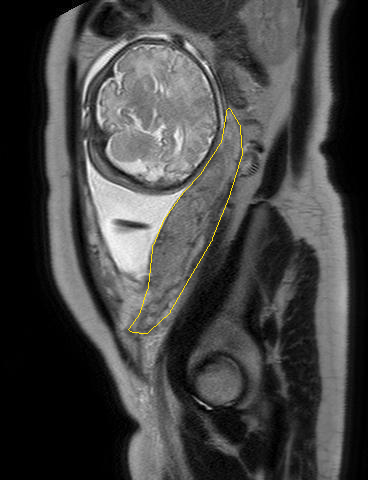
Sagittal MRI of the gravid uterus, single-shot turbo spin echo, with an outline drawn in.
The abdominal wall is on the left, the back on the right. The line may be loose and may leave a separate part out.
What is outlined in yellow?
The placenta accreta region of interest. It is at most about 20% as thick as it is long. It spans about 45% of the picture's height.